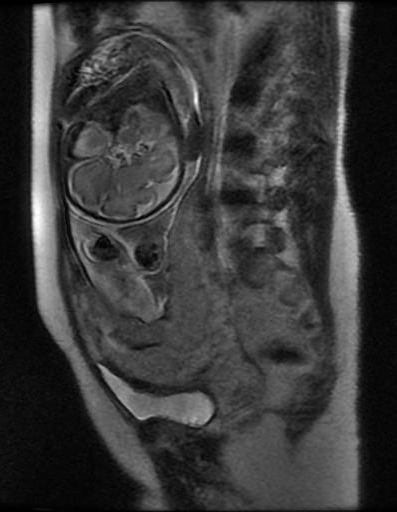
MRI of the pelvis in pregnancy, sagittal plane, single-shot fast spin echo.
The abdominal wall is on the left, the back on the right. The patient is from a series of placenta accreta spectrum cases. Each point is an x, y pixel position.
{"fetal brain": "(130, 196)", "placenta": "(165, 366)", "subcutaneous fat": "(334, 466)"}